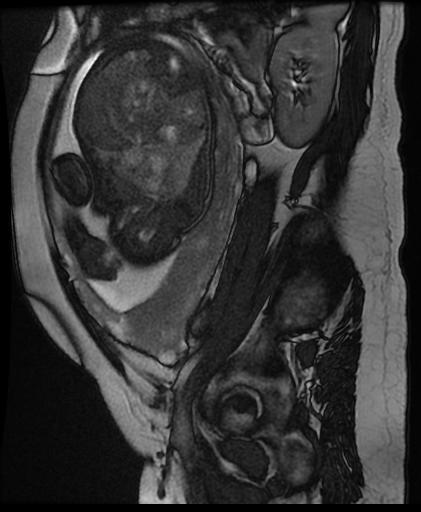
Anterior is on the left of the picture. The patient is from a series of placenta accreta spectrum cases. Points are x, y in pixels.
Sagittal MRI of a pregnant patient, balanced SSFP.
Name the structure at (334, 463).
Gluteal muscle.
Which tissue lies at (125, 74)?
Fetal trunk.
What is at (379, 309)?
Subcutaneous fat.
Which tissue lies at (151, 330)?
Placenta.
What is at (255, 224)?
Iliopsoas muscle.